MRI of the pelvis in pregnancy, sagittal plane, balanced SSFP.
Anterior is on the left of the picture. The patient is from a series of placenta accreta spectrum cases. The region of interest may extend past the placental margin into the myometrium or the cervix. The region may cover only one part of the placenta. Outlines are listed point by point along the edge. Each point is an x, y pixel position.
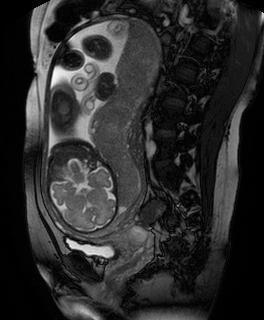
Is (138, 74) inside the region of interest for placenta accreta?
Yes, it is inside.
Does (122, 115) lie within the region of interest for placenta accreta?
Yes, it is inside.
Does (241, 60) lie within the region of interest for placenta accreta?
No, it lies outside the region.
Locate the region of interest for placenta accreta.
Region of interest for placenta accreta: outline (131, 15) (145, 20) (154, 30) (162, 61) (143, 125) (146, 191) (142, 203) (130, 215) (121, 210) (112, 166) (89, 131) (92, 115) (112, 99) (119, 87) (118, 63) (127, 47).